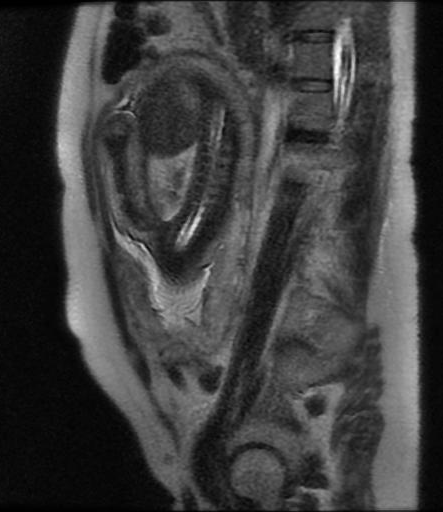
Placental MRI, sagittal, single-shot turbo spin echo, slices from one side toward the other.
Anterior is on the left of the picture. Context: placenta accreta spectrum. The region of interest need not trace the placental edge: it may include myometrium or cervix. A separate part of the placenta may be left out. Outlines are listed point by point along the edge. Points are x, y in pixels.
Image 1: placental region of interest, outline (197, 58) (223, 67) (250, 107) (248, 225) (226, 336) (218, 348) (198, 361) (162, 365) (141, 347) (114, 250) (131, 260) (142, 276) (149, 309) (162, 325) (178, 333) (193, 332) (201, 320) (235, 204) (241, 160) (235, 109) (215, 79) (194, 62).
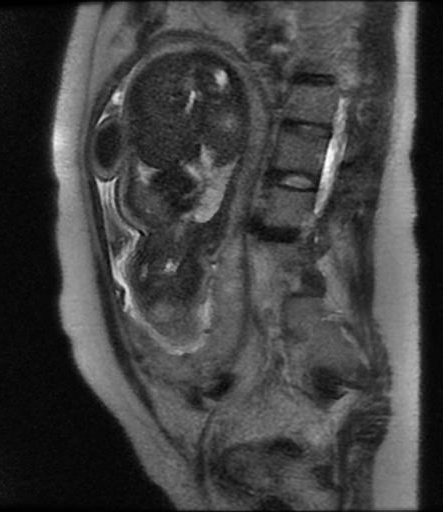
Image 2: region of interest, outline (240, 67) (251, 73) (269, 109) (246, 213) (246, 326) (230, 364) (213, 382) (192, 388) (167, 383) (144, 370) (128, 342) (120, 315) (139, 328) (158, 349) (175, 357) (194, 354) (207, 341) (224, 249) (250, 144) (251, 103).
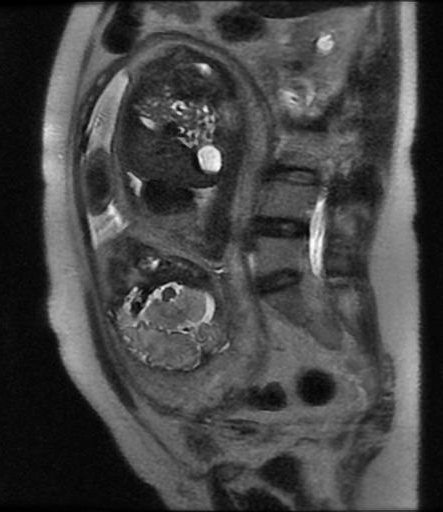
Image 3: region of interest, outline (242, 67) (266, 105) (272, 132) (268, 174) (243, 228) (245, 263) (263, 325) (262, 360) (248, 387) (228, 408) (197, 417) (149, 403) (125, 375) (103, 318) (122, 350) (136, 364) (156, 373) (192, 375) (229, 348) (236, 334) (230, 263) (248, 160).
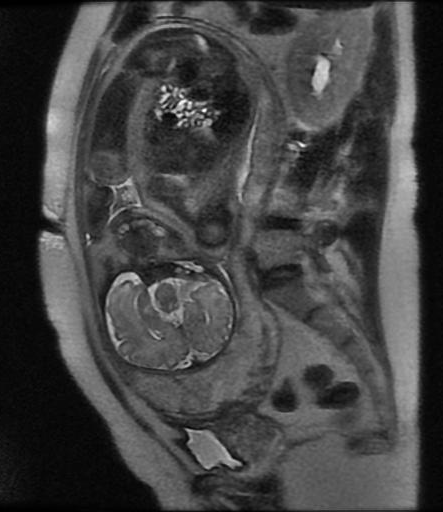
Image 4: region of interest, outline (239, 44) (249, 49) (267, 72) (286, 126) (248, 266) (253, 292) (271, 310) (278, 326) (278, 356) (255, 409) (259, 417) (282, 426) (275, 447) (258, 461) (233, 453) (209, 427) (177, 423) (117, 371) (120, 364) (147, 376) (191, 374) (218, 362) (236, 344) (240, 295) (228, 270) (261, 118).
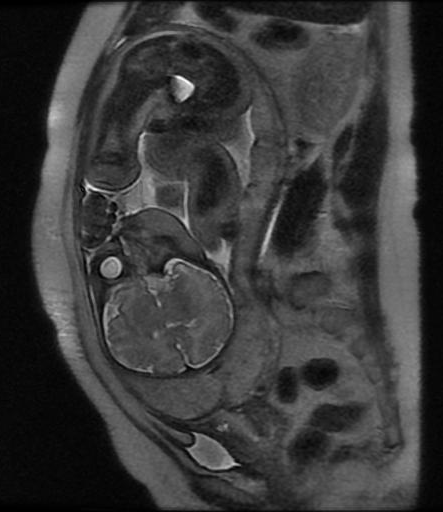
Image 5: region of interest, outline (261, 78) (280, 116) (285, 166) (255, 256) (257, 292) (274, 315) (281, 342) (268, 390) (255, 400) (271, 404) (285, 420) (274, 450) (253, 463) (238, 461) (196, 429) (169, 422) (124, 387) (115, 366) (156, 380) (190, 378) (217, 370) (228, 351) (238, 324) (231, 264) (257, 143) (253, 99).
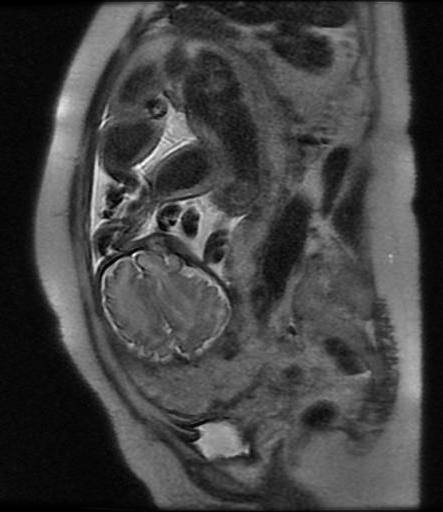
Image 6: region of interest, outline (233, 50) (256, 67) (288, 117) (287, 192) (263, 248) (252, 298) (270, 344) (264, 369) (235, 402) (202, 417) (185, 417) (138, 391) (116, 360) (106, 333) (139, 361) (163, 365) (201, 359) (216, 351) (230, 331) (234, 302) (228, 252) (239, 226) (254, 213) (262, 182) (253, 110).
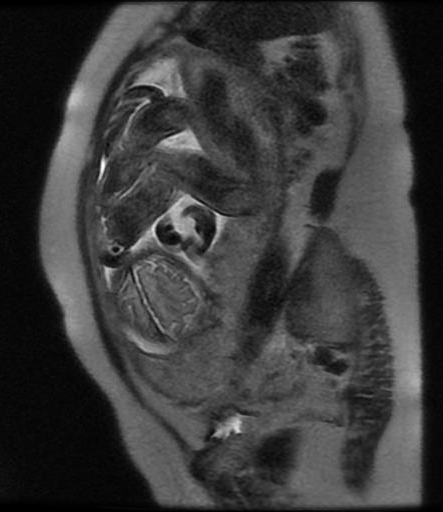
Image 7: region of interest, outline (233, 66) (258, 78) (271, 99) (282, 143) (283, 203) (241, 308) (231, 384) (208, 401) (187, 405) (146, 382) (128, 340) (149, 354) (179, 356) (207, 330) (214, 313) (207, 274) (214, 250) (229, 226) (265, 207) (269, 180).
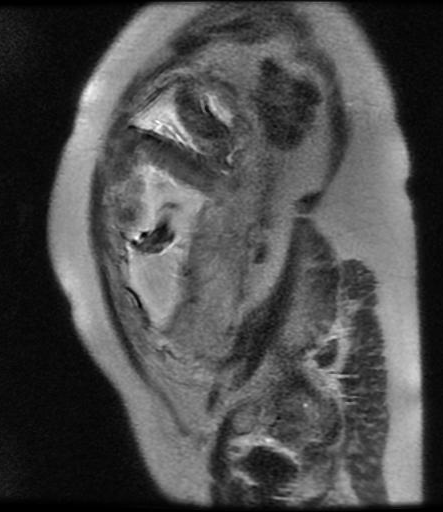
Image 8: region of interest, outline (242, 93) (262, 131) (268, 190) (233, 334) (224, 357) (211, 360) (189, 354) (167, 330) (189, 303) (200, 217) (230, 202) (238, 153) (231, 118).